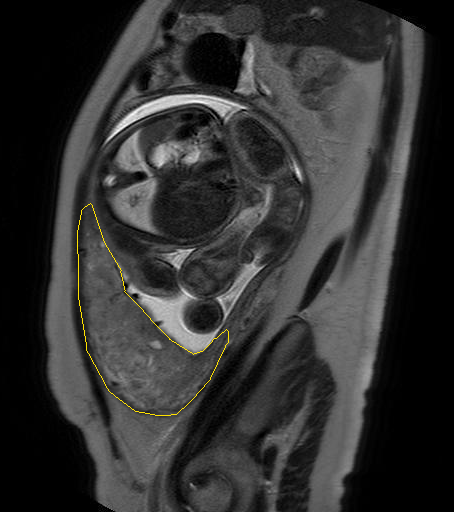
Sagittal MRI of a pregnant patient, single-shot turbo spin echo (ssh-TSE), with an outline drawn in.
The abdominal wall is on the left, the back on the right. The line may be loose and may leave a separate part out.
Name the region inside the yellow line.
The placenta accreta region of interest. It takes up about 5% of the picture's area.